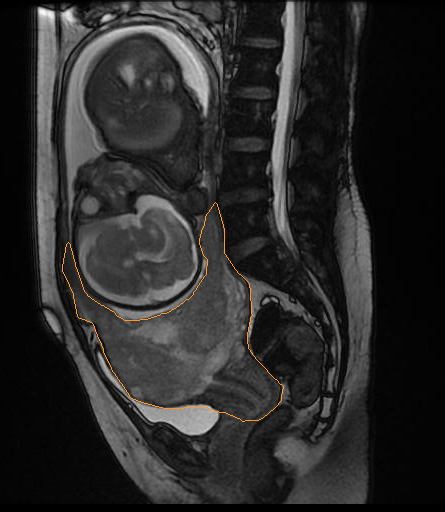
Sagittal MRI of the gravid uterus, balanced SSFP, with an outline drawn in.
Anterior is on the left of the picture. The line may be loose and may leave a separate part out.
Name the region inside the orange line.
The placenta accreta region of interest. It fills about 8% of the picture. From top to bottom the region covers roughly 40% of the picture.